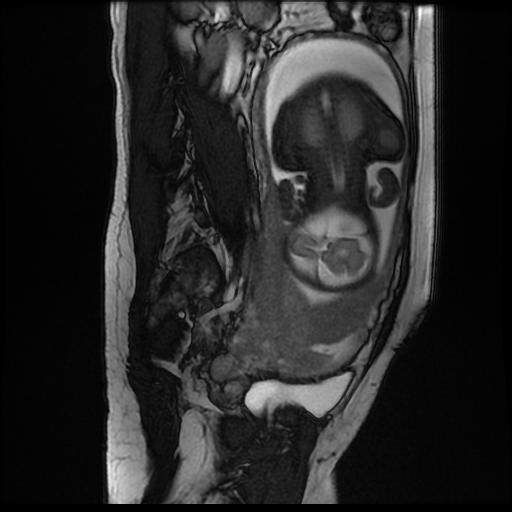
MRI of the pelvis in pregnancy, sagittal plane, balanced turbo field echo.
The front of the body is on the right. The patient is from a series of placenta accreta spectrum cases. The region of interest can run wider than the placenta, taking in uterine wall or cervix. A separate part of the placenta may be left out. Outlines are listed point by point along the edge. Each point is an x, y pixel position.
Placental region of interest: outline 272,179 241,324 217,362 217,377 232,401 257,381 315,384 354,362 389,284 387,265 351,296 328,305 307,302 286,273.
From top to bottom the region covers roughly 45% of the picture.